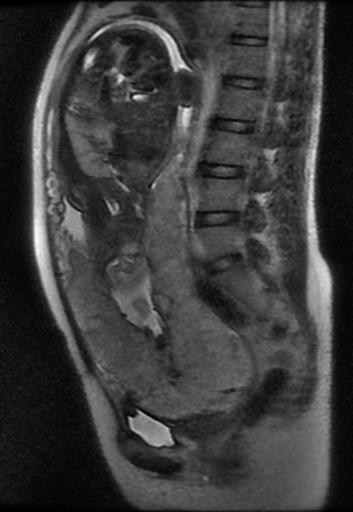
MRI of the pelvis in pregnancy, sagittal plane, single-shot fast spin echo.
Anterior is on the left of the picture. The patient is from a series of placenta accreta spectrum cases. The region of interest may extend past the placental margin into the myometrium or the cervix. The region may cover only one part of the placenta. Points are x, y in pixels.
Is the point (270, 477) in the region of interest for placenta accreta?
No, it is outside.
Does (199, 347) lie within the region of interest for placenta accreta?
Yes, it lies within the region.